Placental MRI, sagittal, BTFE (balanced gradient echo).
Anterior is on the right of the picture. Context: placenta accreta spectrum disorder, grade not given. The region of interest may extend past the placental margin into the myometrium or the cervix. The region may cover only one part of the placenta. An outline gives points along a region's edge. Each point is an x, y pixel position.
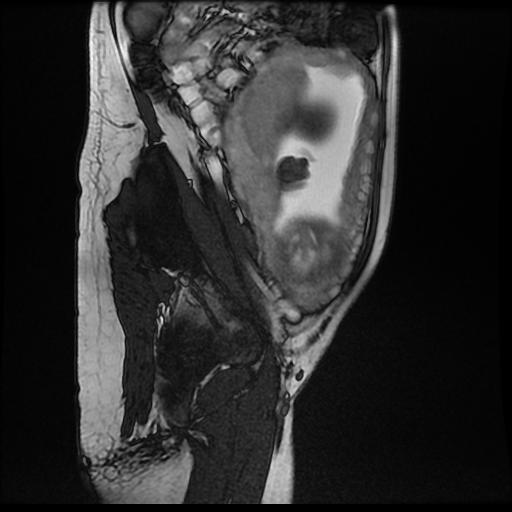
Placental region of interest: outline (278, 46) (241, 85) (225, 113) (224, 124) (229, 180) (253, 232) (259, 262) (277, 198) (270, 173) (281, 134) (276, 120) (301, 91) (306, 72).
Measurements: The region is at most about 25% as thick as it is long.